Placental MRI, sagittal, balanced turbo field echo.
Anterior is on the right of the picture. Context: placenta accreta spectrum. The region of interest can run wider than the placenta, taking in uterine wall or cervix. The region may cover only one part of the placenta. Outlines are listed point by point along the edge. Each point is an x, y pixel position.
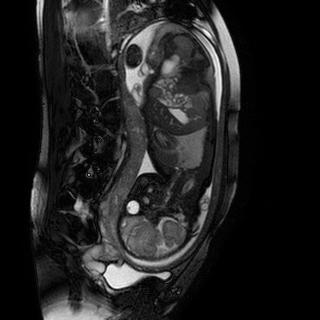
The placental region of interest spans about 55% of the picture's height. It takes up about 3% of the picture's area.
Placental region of interest: outline 120,83 127,148 122,163 99,204 97,224 100,233 98,243 103,253 124,261 112,227 134,179 145,144 145,134 140,112.